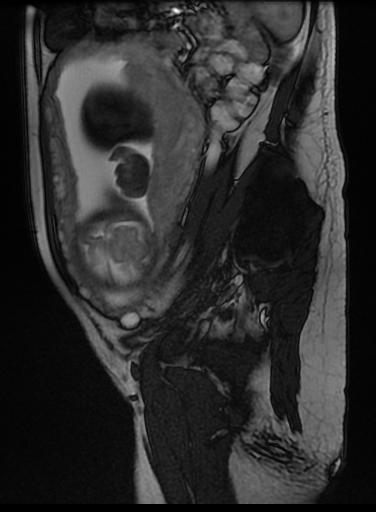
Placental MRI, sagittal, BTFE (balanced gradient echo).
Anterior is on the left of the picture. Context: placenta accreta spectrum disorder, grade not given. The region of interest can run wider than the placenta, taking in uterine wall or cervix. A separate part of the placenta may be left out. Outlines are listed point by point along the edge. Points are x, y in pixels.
At its thickest the region of interest for placenta accreta measures about 20% of its long extent. It fills about 5% of the picture.
Position of the region of interest for placenta accreta: outline 132,43 165,57 207,120 202,160 179,224 176,249 159,276 154,276 160,248 147,197 155,177 160,126 149,104 126,77 128,62 123,58.